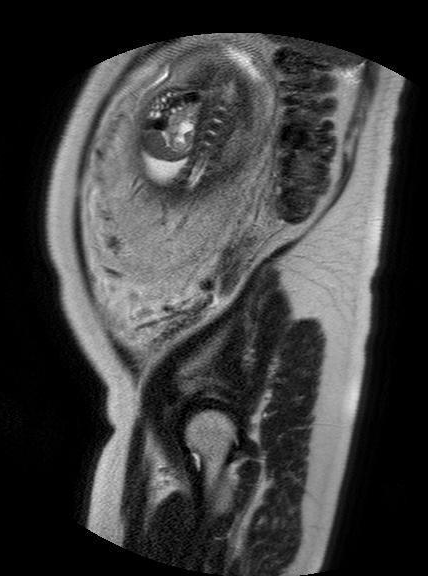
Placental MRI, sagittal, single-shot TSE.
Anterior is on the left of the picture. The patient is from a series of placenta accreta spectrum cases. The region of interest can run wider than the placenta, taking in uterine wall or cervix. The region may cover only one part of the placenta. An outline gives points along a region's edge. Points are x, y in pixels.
- From top to bottom the placental region of interest covers roughly 50% of the picture.
Placental region of interest: outline 157,59 130,124 136,183 146,201 196,207 267,150 208,294 184,329 149,336 118,330 93,288 82,204 89,143 107,97 138,66.